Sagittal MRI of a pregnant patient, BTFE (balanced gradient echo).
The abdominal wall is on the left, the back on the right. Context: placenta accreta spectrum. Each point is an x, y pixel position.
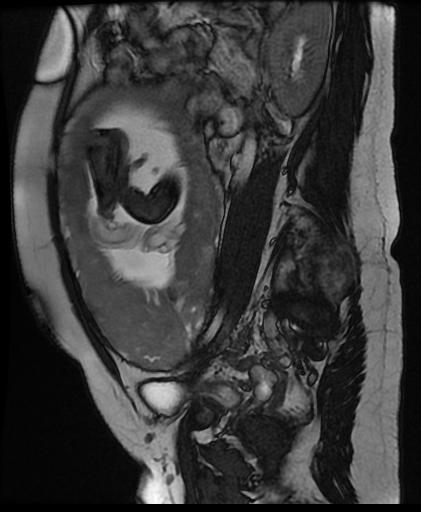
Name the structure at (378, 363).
Subcutaneous fat.
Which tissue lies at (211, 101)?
Maternal bowel.
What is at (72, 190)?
Placenta.
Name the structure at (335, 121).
Paraspinal muscle.
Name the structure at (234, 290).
Iliopsoas muscle.